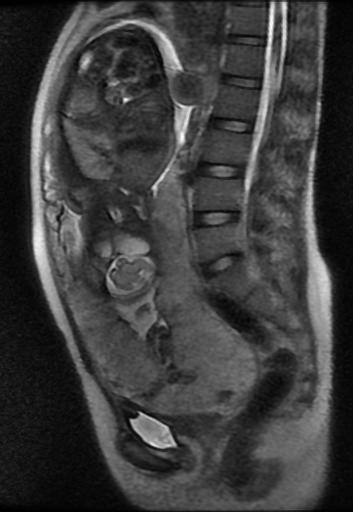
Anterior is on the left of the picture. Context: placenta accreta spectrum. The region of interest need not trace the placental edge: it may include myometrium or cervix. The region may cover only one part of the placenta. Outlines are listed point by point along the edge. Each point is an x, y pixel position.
MRI of the pelvis in pregnancy, sagittal plane, single-shot TSE.
{"placental region of interest": "outline 184,152 185,215 203,295 253,351 253,379 240,405 217,421 155,417 100,373 48,244 50,216 72,236 80,272 157,356 167,354 169,326 154,300 160,277 153,212 156,184"}
The region fills about 12% of the picture. It spans about 55% of the picture's height.